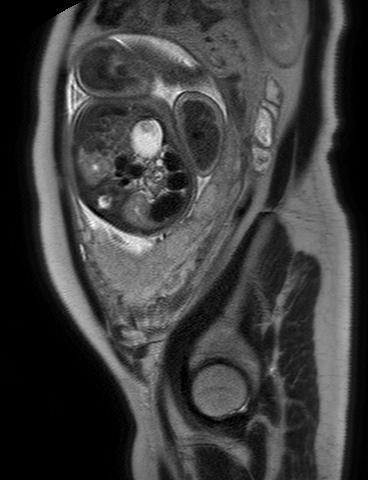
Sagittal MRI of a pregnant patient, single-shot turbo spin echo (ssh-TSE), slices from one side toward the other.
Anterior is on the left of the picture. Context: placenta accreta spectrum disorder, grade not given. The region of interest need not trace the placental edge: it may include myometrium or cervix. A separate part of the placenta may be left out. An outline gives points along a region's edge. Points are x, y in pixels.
Image 1: region of interest for placenta accreta, outline (229, 113) (244, 161) (237, 201) (182, 292) (174, 324) (133, 355) (115, 336) (85, 267) (76, 235) (78, 206) (100, 239) (142, 256) (194, 216) (224, 161).
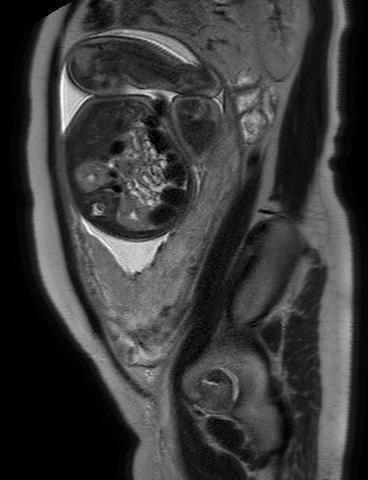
Image 2: region of interest, outline (229, 90) (244, 152) (238, 185) (190, 286) (185, 314) (169, 335) (161, 358) (151, 365) (132, 363) (121, 353) (90, 293) (76, 249) (73, 205) (82, 224) (107, 246) (130, 279) (151, 269) (187, 222) (222, 161).
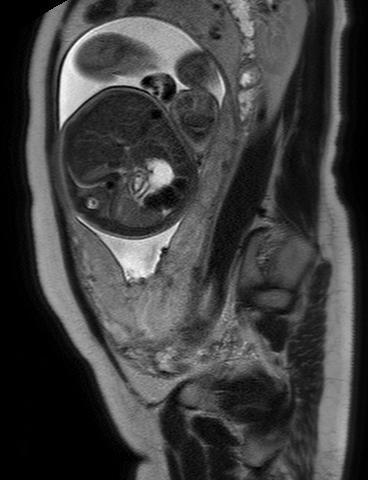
Image 3: region of interest, outline (229, 91) (240, 144) (218, 200) (193, 294) (195, 325) (184, 354) (186, 372) (149, 375) (115, 354) (104, 336) (82, 290) (67, 239) (64, 207) (79, 226) (105, 245) (128, 289) (138, 290) (150, 283) (163, 268) (219, 153).
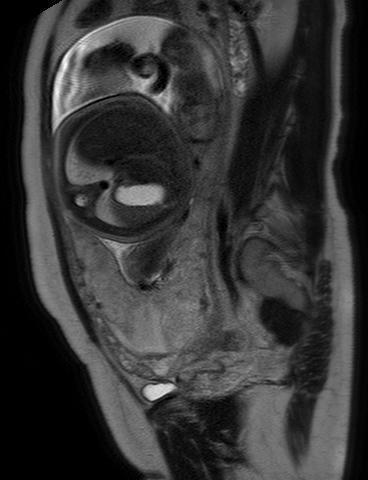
Image 4: region of interest, outline (224, 107) (209, 245) (219, 328) (199, 354) (166, 377) (150, 379) (124, 370) (102, 343) (66, 254) (59, 213) (104, 245) (128, 285) (154, 286) (167, 270) (170, 246) (195, 199) (201, 161) (222, 124).
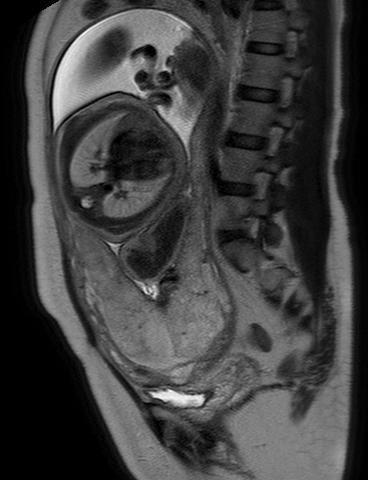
Image 5: region of interest, outline (212, 101) (209, 240) (234, 309) (227, 339) (209, 366) (233, 355) (255, 365) (255, 384) (236, 395) (153, 386) (125, 375) (91, 324) (62, 234) (66, 215) (101, 240) (127, 277) (156, 301) (191, 230) (192, 142).
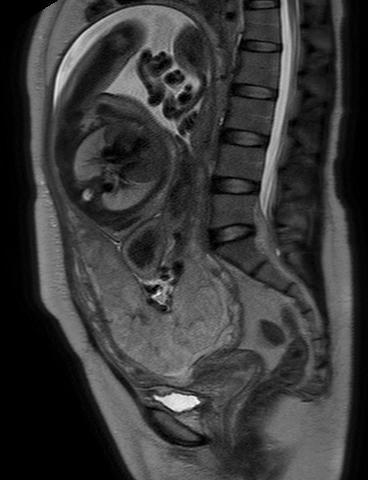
Image 6: region of interest, outline (210, 89) (205, 244) (237, 285) (242, 310) (237, 343) (213, 355) (249, 350) (262, 360) (262, 371) (240, 391) (216, 399) (173, 386) (143, 386) (107, 354) (73, 280) (52, 172) (52, 167) (83, 224) (106, 237) (153, 306) (169, 312) (185, 267) (201, 175) (191, 137).
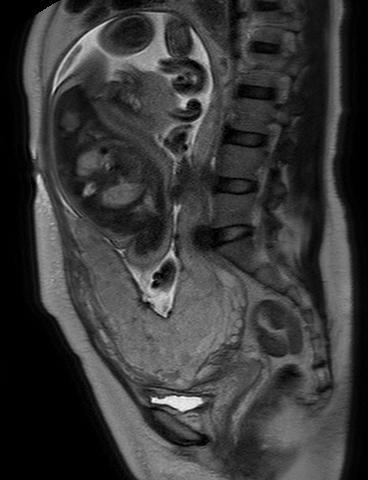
Image 7: region of interest, outline (214, 99) (204, 217) (217, 261) (234, 272) (246, 299) (244, 325) (224, 366) (258, 362) (256, 379) (231, 400) (212, 389) (142, 384) (109, 358) (77, 304) (60, 213) (60, 206) (101, 233) (121, 257) (138, 297) (154, 314) (170, 318) (181, 273) (178, 218) (195, 169) (197, 136).
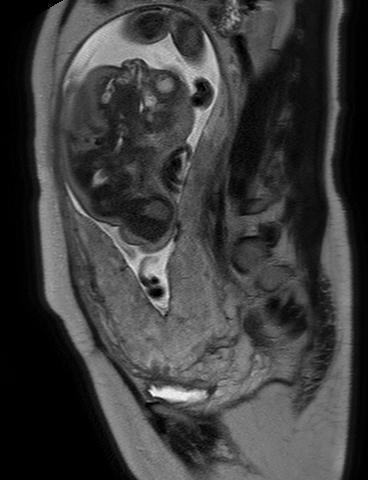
Image 8: region of interest, outline (223, 82) (230, 128) (205, 228) (215, 263) (243, 292) (237, 335) (169, 378) (137, 376) (103, 342) (83, 304) (71, 272) (63, 197) (110, 239) (147, 300) (167, 320) (179, 206).
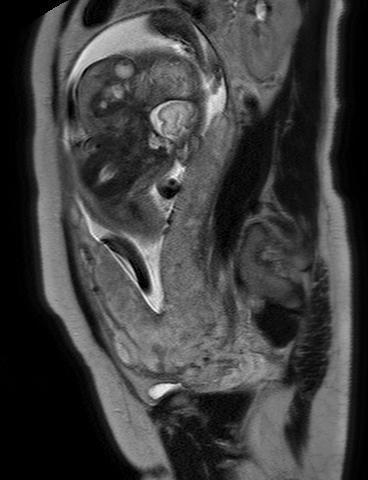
Image 9: region of interest, outline (232, 108) (237, 131) (211, 199) (204, 237) (208, 273) (229, 328) (219, 346) (194, 367) (165, 377) (150, 375) (123, 362) (86, 294) (73, 248) (71, 203) (83, 216) (85, 231) (109, 253) (156, 319) (166, 306) (161, 254) (179, 191) (216, 117).
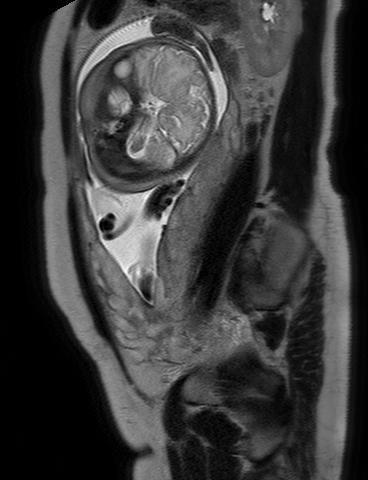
Image 10: region of interest, outline (233, 96) (240, 137) (229, 173) (201, 234) (184, 361) (161, 361) (133, 353) (110, 326) (86, 259) (80, 183) (98, 239) (143, 301) (155, 308) (162, 236) (220, 129).
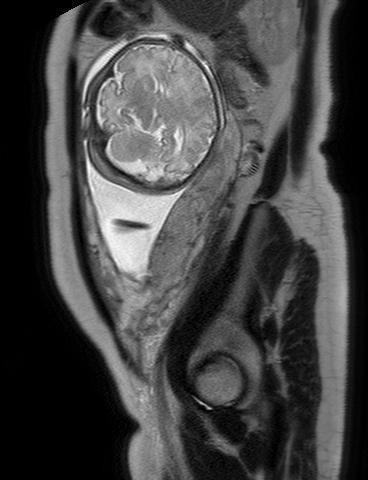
Image 11: region of interest, outline (228, 110) (238, 125) (240, 155) (210, 240) (168, 312) (147, 331) (132, 330) (150, 288) (154, 245) (164, 222) (223, 142).
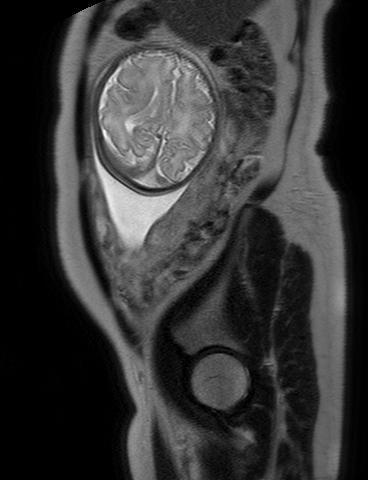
Image 12: region of interest, outline (226, 138) (224, 176) (215, 210) (172, 253) (146, 250) (150, 232) (208, 164).